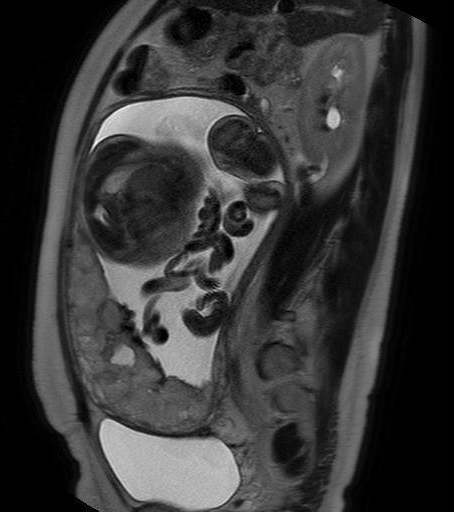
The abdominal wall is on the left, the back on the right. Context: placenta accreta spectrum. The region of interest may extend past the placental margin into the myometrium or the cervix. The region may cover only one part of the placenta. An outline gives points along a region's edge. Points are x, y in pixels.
Placental MRI, sagittal.
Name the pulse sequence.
Single-shot turbo spin echo.
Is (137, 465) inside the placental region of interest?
No.
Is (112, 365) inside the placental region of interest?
Yes, it lies within the region.
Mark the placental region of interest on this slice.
Placental region of interest: outline 73,216 98,260 107,295 120,304 118,317 123,329 153,362 163,383 175,380 200,390 210,384 218,388 212,416 195,430 180,436 148,432 106,413 86,389 64,306 65,256.